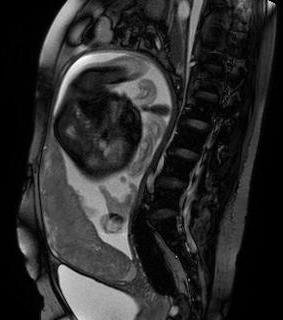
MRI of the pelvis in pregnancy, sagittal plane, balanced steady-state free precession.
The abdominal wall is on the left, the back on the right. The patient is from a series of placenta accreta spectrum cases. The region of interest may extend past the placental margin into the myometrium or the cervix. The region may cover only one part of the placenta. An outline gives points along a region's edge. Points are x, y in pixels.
Placenta accreta region of interest: outline (49, 139) (54, 140) (65, 180) (98, 238) (133, 263) (136, 272) (130, 279) (97, 278) (52, 254) (44, 234) (39, 194) (40, 162).
From top to bottom the region covers roughly 45% of the picture. At its thickest the region measures about 30% of its long extent.